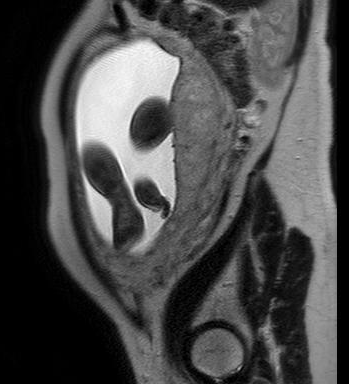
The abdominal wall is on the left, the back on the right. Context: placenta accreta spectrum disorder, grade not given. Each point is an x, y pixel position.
Sagittal MRI of the gravid uterus, single-shot fast spin echo.
Position of the maternal kidney: (270, 36).
Position of the amniotic fluid: (112, 91).
Position of the subcutaneous fat: (302, 194).
Position of the hip bone: (257, 205).
Position of the placenta: (195, 209).
Position of the gluteal muscle: (289, 291) and (288, 328).
Position of the iliopsoas muscle: (187, 296).